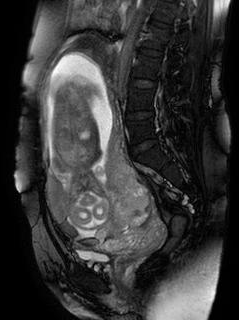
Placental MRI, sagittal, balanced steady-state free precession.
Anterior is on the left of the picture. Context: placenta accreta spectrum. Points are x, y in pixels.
Maternal vertebral body: (140, 101).
Amniotic fluid: (102, 111).
Fetal trunk: (67, 134) and (81, 169).
Placenta: (121, 182).
Subcutaneous fat: (196, 299).